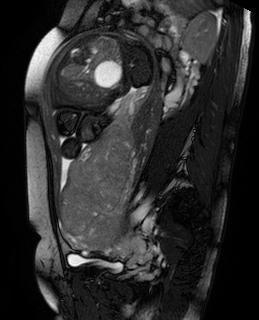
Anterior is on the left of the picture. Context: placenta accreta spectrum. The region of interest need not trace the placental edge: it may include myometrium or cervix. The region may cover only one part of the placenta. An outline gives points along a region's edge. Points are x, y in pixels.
Sagittal MRI of a pregnant patient, BTFE (balanced gradient echo).
{"placenta accreta region of interest": "outline 136,100 149,105 155,133 133,188 119,242 97,255 74,249 59,228 57,208 69,185 69,171 115,114"}
The region is at most about 45% as thick as it is long. It takes up about 11% of the picture's area.